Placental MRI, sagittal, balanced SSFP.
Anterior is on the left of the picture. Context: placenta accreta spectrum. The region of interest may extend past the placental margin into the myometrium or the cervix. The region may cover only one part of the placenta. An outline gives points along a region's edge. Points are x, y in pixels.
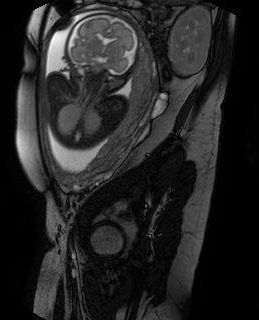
From top to bottom the placenta accreta region of interest covers roughly 50% of the picture.
Position of the placenta accreta region of interest: outline (143, 29) (153, 49) (158, 75) (159, 89) (152, 109) (128, 155) (116, 170) (86, 192) (67, 194) (54, 172) (54, 162) (67, 173) (83, 171) (124, 121) (131, 105) (134, 78) (143, 56).